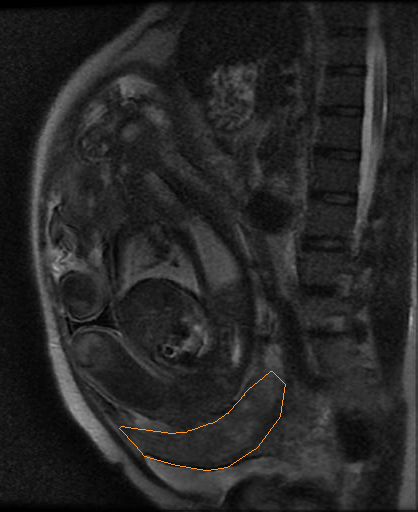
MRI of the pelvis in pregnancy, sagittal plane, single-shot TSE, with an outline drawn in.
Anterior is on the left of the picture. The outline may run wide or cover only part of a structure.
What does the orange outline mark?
The region of interest for placenta accreta. It takes up about 3% of the picture's area. From top to bottom the region covers roughly 20% of the picture.